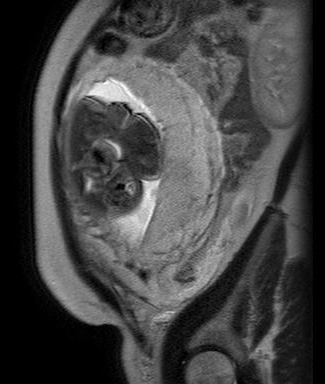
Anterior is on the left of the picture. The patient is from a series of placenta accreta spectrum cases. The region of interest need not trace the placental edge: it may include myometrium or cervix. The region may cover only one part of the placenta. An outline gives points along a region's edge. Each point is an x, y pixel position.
MRI of the pelvis in pregnancy, sagittal plane, single-shot turbo spin echo.
Position of the region of interest for placenta accreta: outline 130,56 167,66 193,91 216,126 223,162 210,242 185,261 163,269 138,267 134,259 152,222 161,185 166,155 163,125 122,82 85,75 114,57.
Measurements: The region takes up about 10% of the picture's area. It spans about 55% of the picture's height.